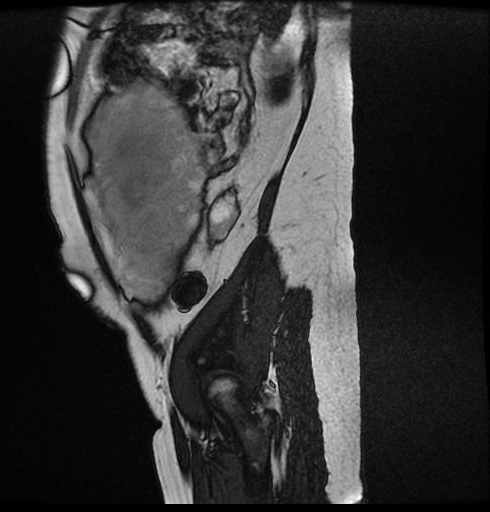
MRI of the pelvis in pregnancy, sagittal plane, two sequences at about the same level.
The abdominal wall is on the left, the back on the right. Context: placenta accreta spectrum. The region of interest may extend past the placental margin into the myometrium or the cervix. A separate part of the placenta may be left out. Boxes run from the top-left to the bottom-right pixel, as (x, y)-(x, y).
Image 1, balanced turbo field echo: placental region of interest, box (81, 73)-(204, 305).
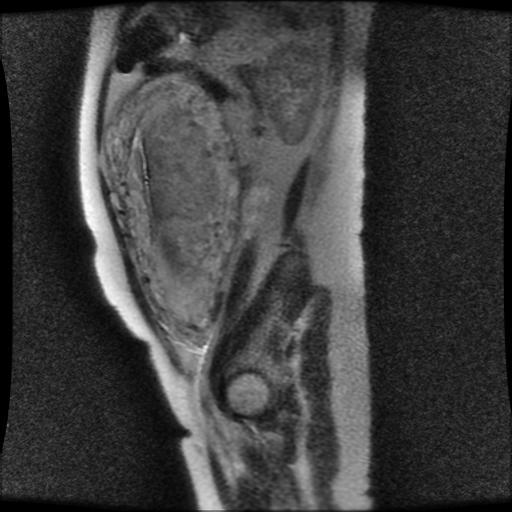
Image 2, single-shot fast spin echo: region of interest, box (100, 76)-(238, 345).